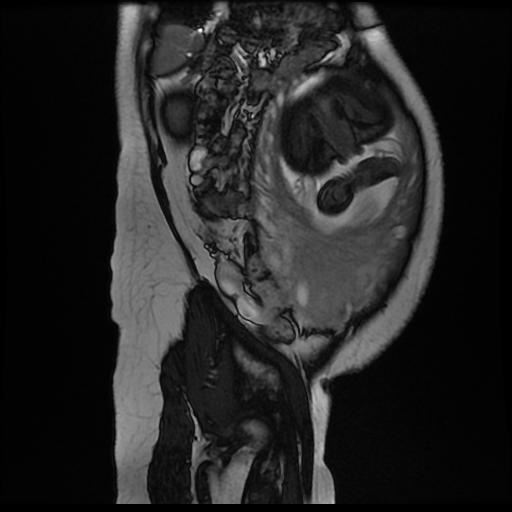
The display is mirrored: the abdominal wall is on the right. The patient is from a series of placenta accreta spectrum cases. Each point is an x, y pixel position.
Sagittal MRI of the gravid uterus, balanced turbo field echo.
{"fetal limb": "(335, 193)", "placenta": "(324, 253)", "subcutaneous fat": "(152, 260)", "hip or thigh muscle": "(285, 415) and (297, 479)"}